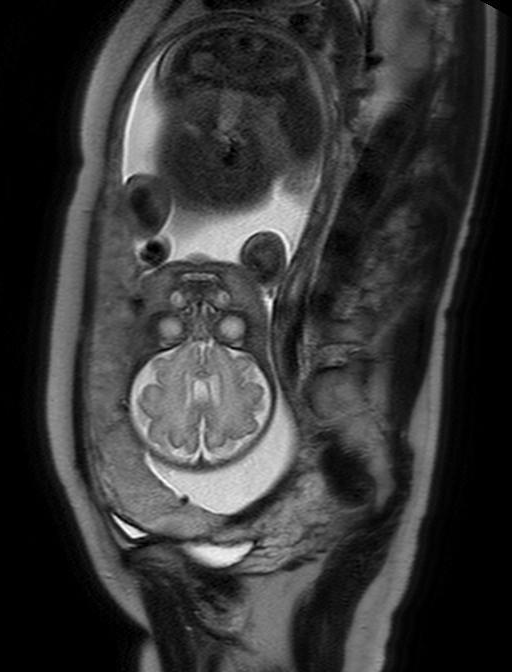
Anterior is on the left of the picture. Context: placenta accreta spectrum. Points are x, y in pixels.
Sagittal MRI of a pregnant patient, single-shot fast spin echo.
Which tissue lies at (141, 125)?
Amniotic fluid.
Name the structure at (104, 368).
Placenta.
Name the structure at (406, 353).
Paraspinal muscle.
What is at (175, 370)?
Fetal brain.
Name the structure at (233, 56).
Fetal trunk.